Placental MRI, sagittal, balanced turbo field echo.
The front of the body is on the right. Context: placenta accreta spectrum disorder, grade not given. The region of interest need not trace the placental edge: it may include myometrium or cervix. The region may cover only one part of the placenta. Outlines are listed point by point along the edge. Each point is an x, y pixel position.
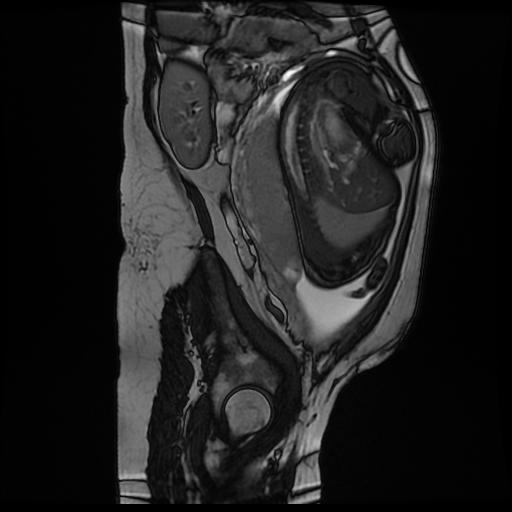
The placental region of interest is at most about 25% as thick as it is long. It spans about 45% of the picture's height.
Position of the placental region of interest: outline 265,95 252,104 236,139 232,199 245,232 257,247 264,277 287,310 300,319 294,292 300,271 298,243 279,168 276,112.